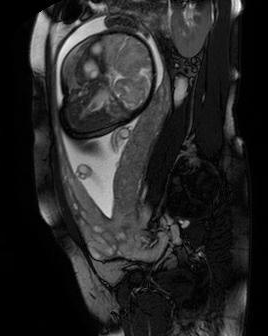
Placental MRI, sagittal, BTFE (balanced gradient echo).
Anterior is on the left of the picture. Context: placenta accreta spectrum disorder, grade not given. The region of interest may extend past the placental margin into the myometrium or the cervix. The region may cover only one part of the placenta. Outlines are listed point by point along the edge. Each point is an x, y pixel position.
Placenta accreta region of interest: outline 166,70 171,106 148,153 138,226 124,252 107,258 95,258 69,206 61,176 57,127 75,179 95,209 109,220 114,215 114,177 120,160 159,89.
- The region spans about 55% of the picture's height.
- It fills about 7% of the picture.